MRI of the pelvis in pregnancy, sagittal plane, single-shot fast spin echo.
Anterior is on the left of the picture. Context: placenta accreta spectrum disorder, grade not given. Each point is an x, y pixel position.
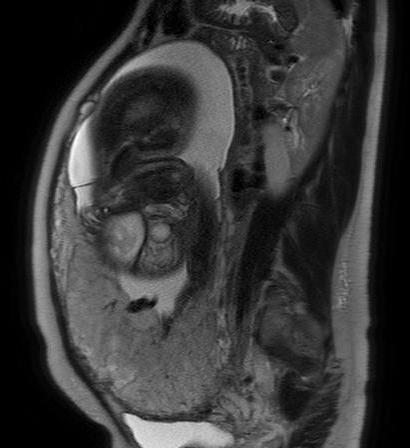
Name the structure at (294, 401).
Gluteal muscle.
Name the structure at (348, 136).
Paraspinal muscle.
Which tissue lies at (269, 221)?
Iliopsoas muscle.
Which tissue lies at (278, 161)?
Maternal kidney.
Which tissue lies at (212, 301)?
Myometrium.